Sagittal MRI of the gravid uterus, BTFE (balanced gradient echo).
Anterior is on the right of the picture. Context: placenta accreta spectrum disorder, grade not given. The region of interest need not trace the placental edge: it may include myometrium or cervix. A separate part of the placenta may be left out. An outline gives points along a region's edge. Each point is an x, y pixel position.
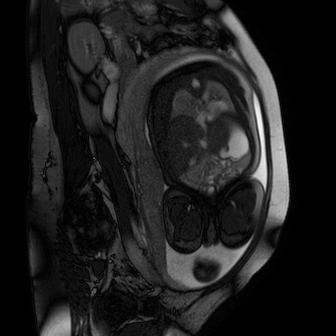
Measurements: The placental region of interest is at most about 15% as thick as it is long.
Placental region of interest: outline 144,136 135,161 138,195 146,228 149,253 157,272 167,286 164,232 160,209 162,182 153,153.